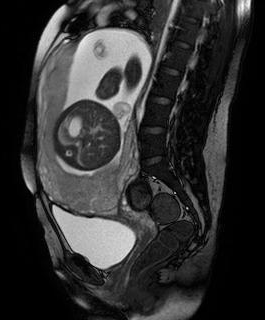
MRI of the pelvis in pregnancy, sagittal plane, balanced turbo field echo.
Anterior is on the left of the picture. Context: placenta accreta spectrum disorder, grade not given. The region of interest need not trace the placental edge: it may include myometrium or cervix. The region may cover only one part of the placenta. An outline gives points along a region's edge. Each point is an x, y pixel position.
Position of the placental region of interest: outline 67,39 73,45 67,68 65,95 51,131 51,157 62,172 69,176 93,175 120,160 133,122 136,166 127,180 122,202 130,211 147,214 154,231 147,241 129,225 117,219 72,212 49,198 44,190 37,166 37,88 45,62 57,46.
Measurements: From top to bottom the region covers roughly 65% of the picture. It takes up about 9% of the picture's area.